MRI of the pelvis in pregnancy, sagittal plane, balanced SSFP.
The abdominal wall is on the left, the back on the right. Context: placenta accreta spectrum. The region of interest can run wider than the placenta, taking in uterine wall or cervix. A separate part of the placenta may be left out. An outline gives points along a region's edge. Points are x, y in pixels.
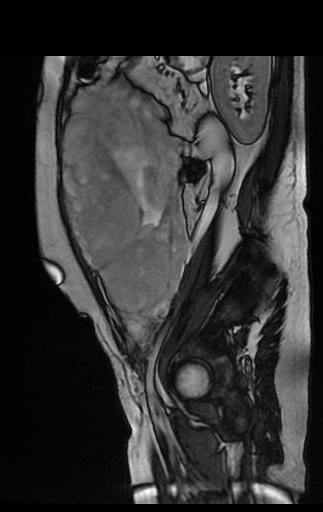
{"placenta accreta region of interest": "outline 91,87 154,106 178,141 185,255 161,318 128,314 109,300 76,234 63,168 64,133 73,115 90,122 115,159 141,220 155,224 164,210 149,201 147,147 114,139 77,103 82,89"}
The region is at most about 35% as thick as it is long. From top to bottom the region covers roughly 45% of the picture.